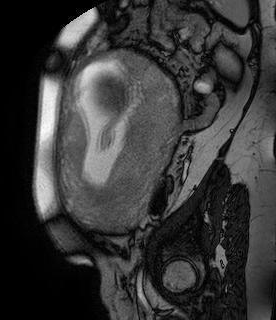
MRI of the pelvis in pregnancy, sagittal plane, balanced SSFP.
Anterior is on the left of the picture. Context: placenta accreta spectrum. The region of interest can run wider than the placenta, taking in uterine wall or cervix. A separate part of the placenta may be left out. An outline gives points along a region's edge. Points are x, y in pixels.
- The placenta accreta region of interest fills about 13% of the picture.
Placenta accreta region of interest: outline 128,48 137,49 169,70 181,102 181,126 151,194 148,213 124,234 85,226 65,210 57,182 57,136 61,109 69,107 79,117 84,135 80,176 90,186 102,188 125,144 130,116 144,100 141,88 117,55.